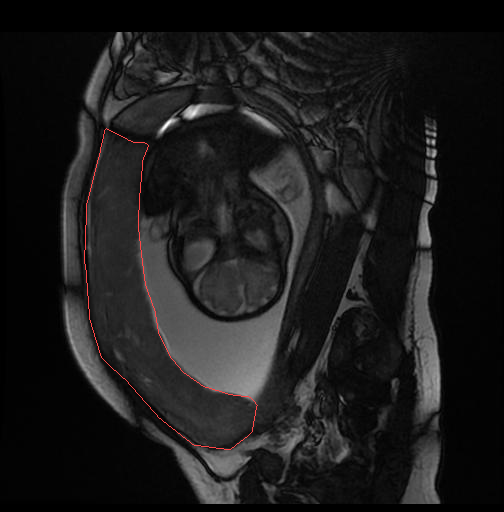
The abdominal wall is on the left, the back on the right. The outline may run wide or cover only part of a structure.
Sagittal MRI of a pregnant patient, balanced turbo field echo, with an outline drawn in.
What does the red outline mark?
The region of interest for placenta accreta. It is at most about 20% as thick as it is long.